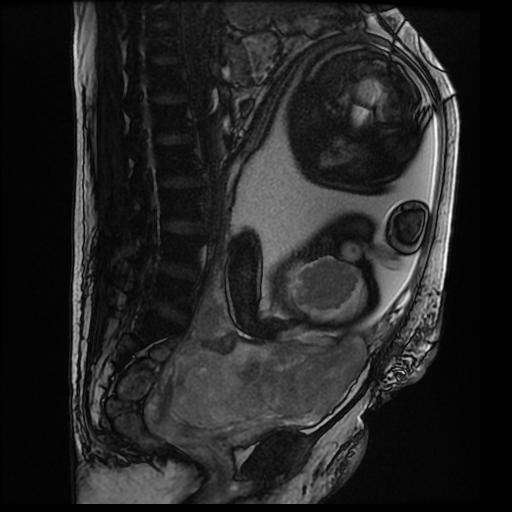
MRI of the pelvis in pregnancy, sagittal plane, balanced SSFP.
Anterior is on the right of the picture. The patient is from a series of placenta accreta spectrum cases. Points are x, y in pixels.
{"amniotic fluid": "(270, 200) and (318, 205)", "maternal vertebral body": "(178, 203)", "fetal brain": "(329, 283)", "cervix": "(187, 430)"}